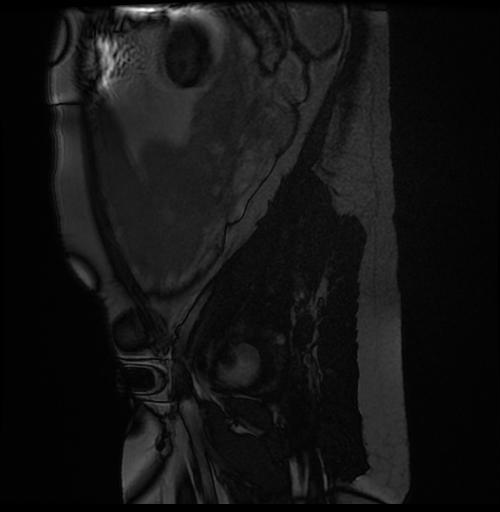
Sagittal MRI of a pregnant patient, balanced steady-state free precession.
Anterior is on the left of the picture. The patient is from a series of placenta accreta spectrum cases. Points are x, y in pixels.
Subcutaneous fat: (374, 73) and (375, 209).
Gluteal muscle: (319, 239) and (320, 422).
Placenta: (181, 250).
Hip or thigh muscle: (247, 453).